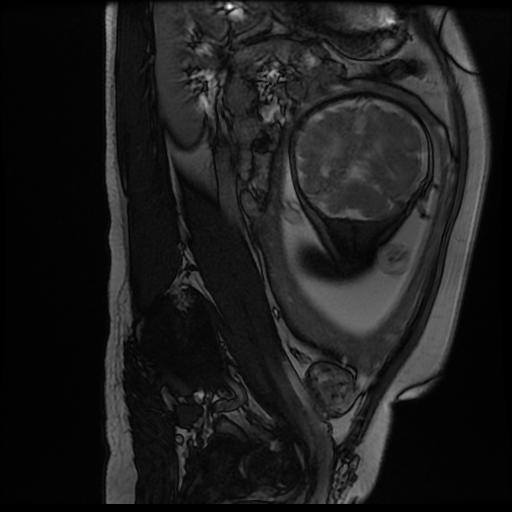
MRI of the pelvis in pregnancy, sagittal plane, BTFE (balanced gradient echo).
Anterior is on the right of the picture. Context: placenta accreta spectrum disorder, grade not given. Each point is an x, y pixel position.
Position of the paraspinal muscle: (128, 53) and (154, 260).
Position of the maternal bowel: (325, 76).
Position of the fetal brain: (398, 158).
Position of the iliopsoas muscle: (202, 241).
Position of the myometrium: (298, 332).
Position of the placenta: (376, 352).
Position of the gluteal muscle: (155, 453).
Position of the femoral head: (262, 465).